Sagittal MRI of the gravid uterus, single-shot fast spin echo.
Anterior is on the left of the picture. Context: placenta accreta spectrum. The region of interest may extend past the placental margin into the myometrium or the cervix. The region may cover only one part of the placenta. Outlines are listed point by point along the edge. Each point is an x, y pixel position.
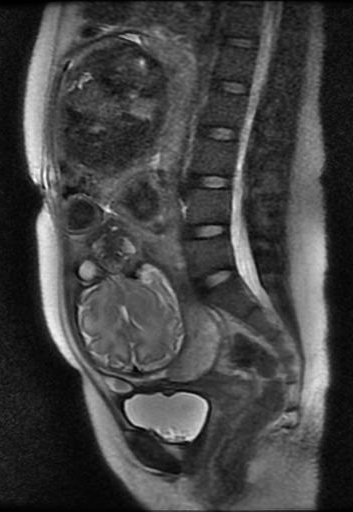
{"region of interest for placenta accreta": "outline 143,34 187,48 196,66 198,92 187,124 180,176 179,221 182,259 191,287 208,308 222,317 230,365 255,376 258,390 255,399 251,401 237,404 217,394 167,379 168,369 186,345 188,328 181,296 163,243 163,233 171,217 171,195 163,172 163,144 176,105 180,83 178,74 151,49 143,39"}
The region fills about 5% of the picture.